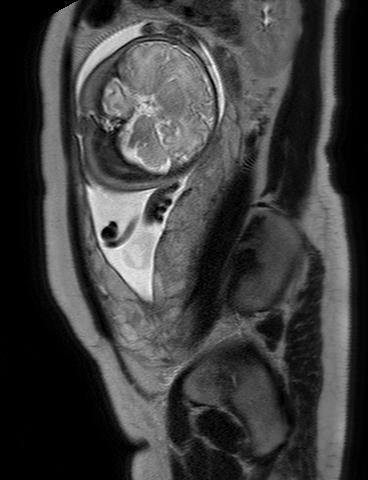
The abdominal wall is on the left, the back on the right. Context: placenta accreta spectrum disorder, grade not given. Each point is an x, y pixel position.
Placental MRI, sagittal, single-shot turbo spin echo (ssh-TSE).
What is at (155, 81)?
Fetal brain.
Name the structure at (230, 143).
Myometrium.
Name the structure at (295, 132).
Paraspinal muscle.
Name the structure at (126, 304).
Placenta.
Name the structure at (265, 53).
Maternal kidney.